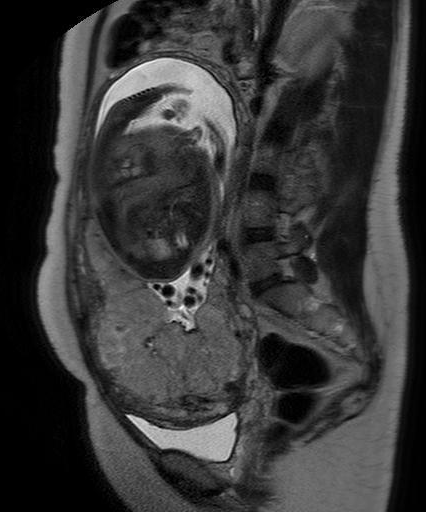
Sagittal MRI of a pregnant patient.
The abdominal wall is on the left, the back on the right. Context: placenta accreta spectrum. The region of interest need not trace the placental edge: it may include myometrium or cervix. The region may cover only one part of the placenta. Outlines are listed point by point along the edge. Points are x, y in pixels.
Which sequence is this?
Single-shot turbo spin echo (ssh-TSE).
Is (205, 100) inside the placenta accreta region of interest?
No.
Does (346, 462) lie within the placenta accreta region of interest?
No, it lies outside the region.
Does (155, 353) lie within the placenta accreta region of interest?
Yes, it is inside.
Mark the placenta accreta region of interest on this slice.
Placenta accreta region of interest: outline 83,213 119,268 182,328 194,327 208,297 226,232 236,240 257,351 255,379 241,406 191,427 130,411 118,400 95,354 75,271.